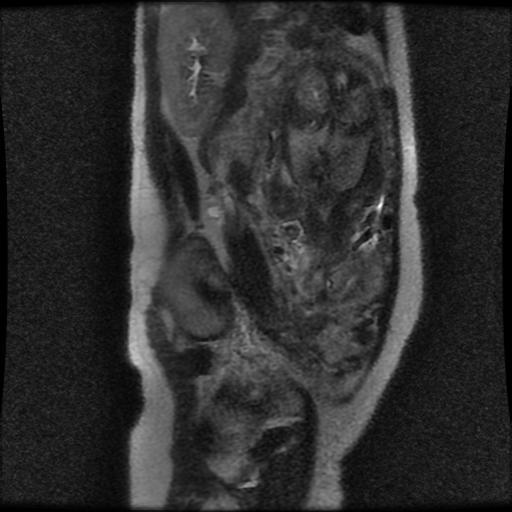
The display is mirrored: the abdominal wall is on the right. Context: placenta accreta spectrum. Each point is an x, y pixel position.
Sagittal MRI of the gravid uterus, single-shot turbo spin echo (ssh-TSE).
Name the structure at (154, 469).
Subcutaneous fat.
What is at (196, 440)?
Gluteal muscle.
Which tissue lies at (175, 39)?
Maternal kidney.
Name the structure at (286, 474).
Hip or thigh muscle.
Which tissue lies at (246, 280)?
Iliopsoas muscle.